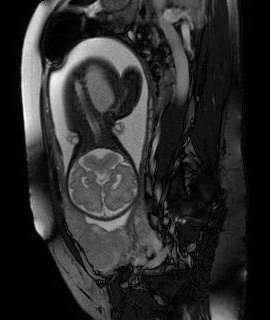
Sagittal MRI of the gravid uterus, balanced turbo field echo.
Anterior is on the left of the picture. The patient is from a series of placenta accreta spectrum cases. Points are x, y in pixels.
Position of the maternal bowel: (55, 52).
Position of the fetal trunk: (98, 89).
Position of the amniotic fluid: (134, 125).
Position of the fetal face or neck: (86, 141).
Position of the fetal brain: (109, 164) and (91, 196).
Position of the placenta: (115, 241).